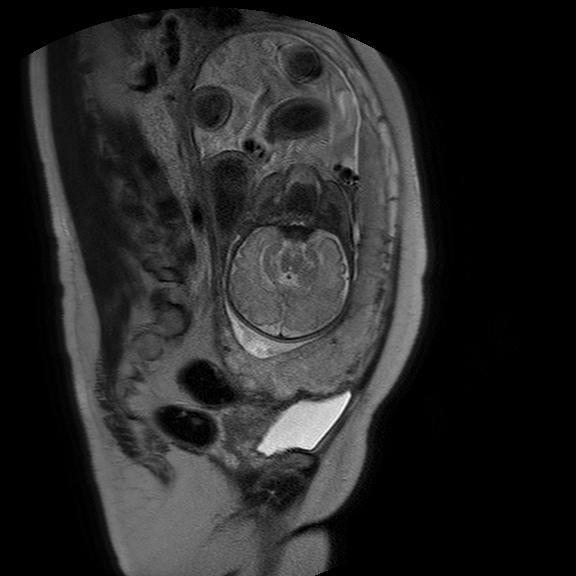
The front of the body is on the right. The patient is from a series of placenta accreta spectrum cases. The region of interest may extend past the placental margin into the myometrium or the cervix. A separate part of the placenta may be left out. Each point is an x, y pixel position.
Sagittal MRI of the gravid uterus, single-shot turbo spin echo (ssh-TSE).
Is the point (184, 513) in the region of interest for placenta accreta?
No, it is outside.
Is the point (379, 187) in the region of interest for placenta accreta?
Yes.